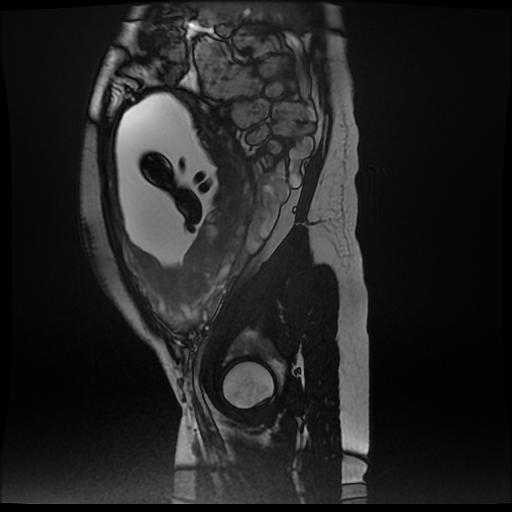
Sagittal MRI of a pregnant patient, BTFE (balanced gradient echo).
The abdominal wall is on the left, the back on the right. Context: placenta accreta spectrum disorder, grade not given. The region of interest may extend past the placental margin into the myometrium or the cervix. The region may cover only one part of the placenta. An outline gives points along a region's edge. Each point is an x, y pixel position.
Region of interest for placenta accreta: outline 175,91 205,98 220,115 240,142 256,188 233,275 202,328 184,334 170,329 148,306 123,260 124,235 168,268 179,265 208,214 218,208 219,169 205,151 192,112.
The region fills about 5% of the picture.